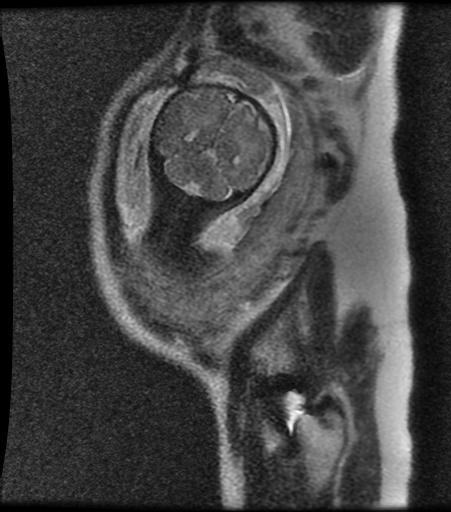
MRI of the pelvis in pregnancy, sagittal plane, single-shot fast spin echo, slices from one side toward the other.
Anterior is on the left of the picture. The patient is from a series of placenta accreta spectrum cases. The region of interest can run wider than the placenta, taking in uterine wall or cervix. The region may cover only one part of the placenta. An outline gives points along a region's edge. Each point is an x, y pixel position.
Image 1: placenta accreta region of interest, outline (290, 90) (296, 92) (309, 117) (315, 158) (299, 215) (267, 278) (235, 319) (205, 337) (179, 334) (146, 314) (126, 295) (119, 266) (121, 247) (146, 273) (167, 283) (210, 281) (243, 246) (265, 204) (281, 186) (293, 145).
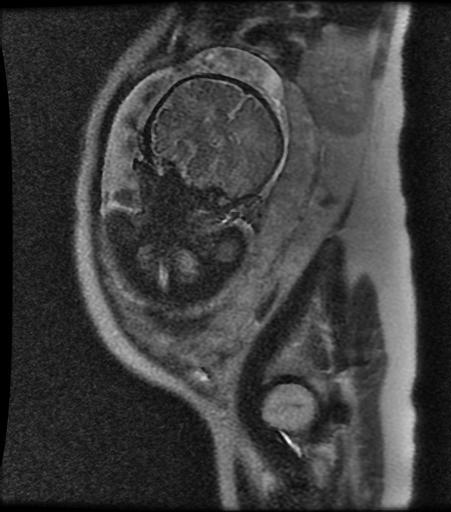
Image 2: region of interest, outline (285, 79) (300, 91) (315, 130) (317, 162) (301, 217) (271, 273) (251, 327) (212, 365) (165, 357) (126, 331) (120, 317) (123, 305) (133, 305) (154, 328) (179, 338) (206, 332) (246, 268) (289, 156).
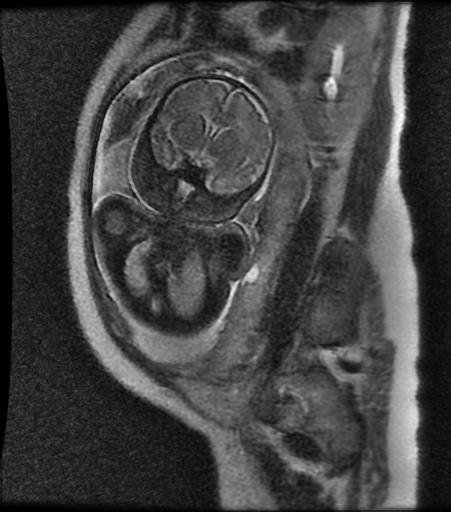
Image 3: region of interest, outline (256, 65) (295, 99) (304, 133) (307, 178) (267, 323) (266, 351) (249, 379) (226, 386) (171, 372) (158, 364) (197, 363) (211, 350) (261, 248) (281, 129) (274, 99) (251, 82).
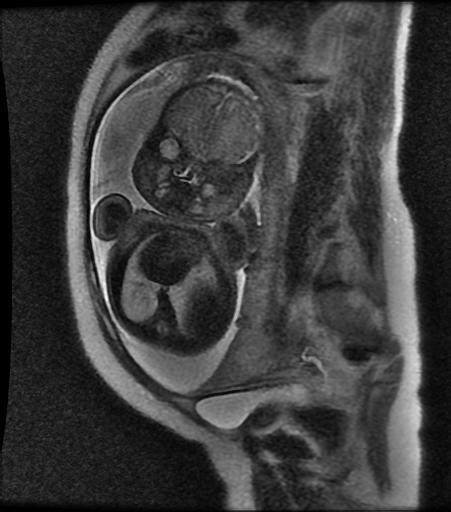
Image 4: region of interest, outline (248, 62) (288, 90) (291, 115) (275, 228) (273, 359) (266, 371) (250, 380) (202, 391) (239, 334) (239, 310) (252, 265) (264, 241) (265, 178) (271, 152) (271, 119) (267, 105) (243, 67).
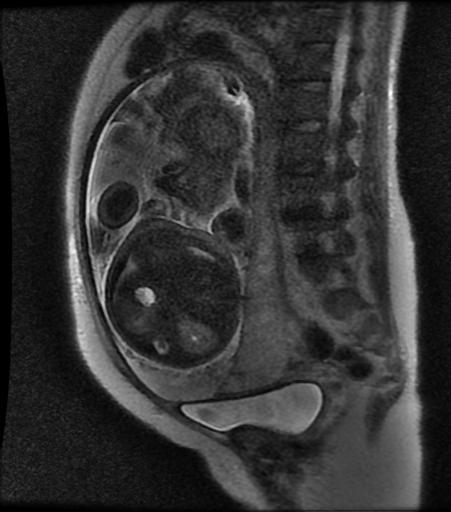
Image 5: region of interest, outline (260, 90) (264, 90) (269, 116) (269, 182) (284, 297) (294, 311) (306, 361) (294, 380) (242, 396) (215, 397) (234, 369) (244, 321) (256, 236) (255, 104).
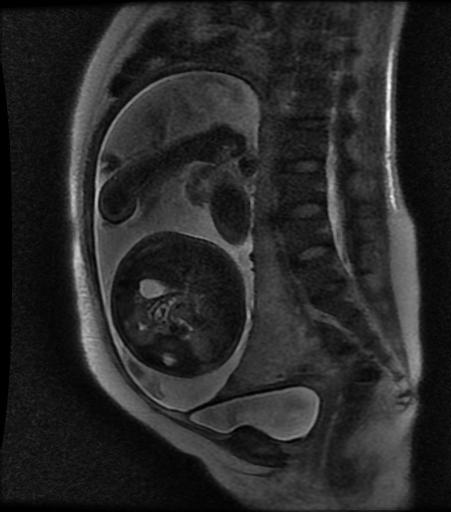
Image 6: region of interest, outline (263, 115) (272, 119) (273, 225) (283, 273) (339, 373) (330, 389) (287, 383) (221, 395) (252, 339) (258, 280) (252, 234).
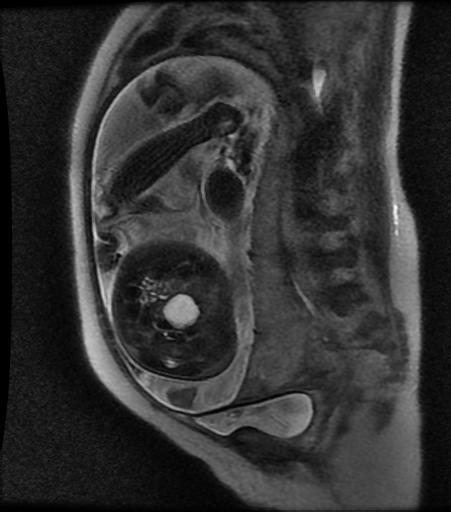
Image 7: region of interest, outline (279, 107) (286, 131) (278, 180) (281, 240) (294, 289) (330, 342) (342, 376) (336, 390) (293, 389) (235, 402) (253, 353) (253, 218).
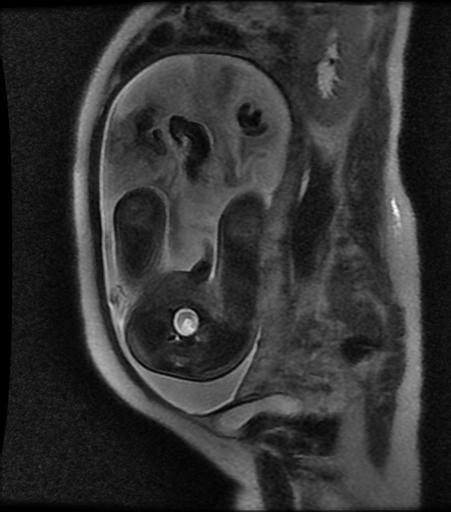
Image 8: region of interest, outline (298, 121) (298, 179) (283, 223) (291, 303) (288, 345) (262, 387) (241, 399) (261, 339) (259, 247) (263, 223) (285, 173) (294, 123).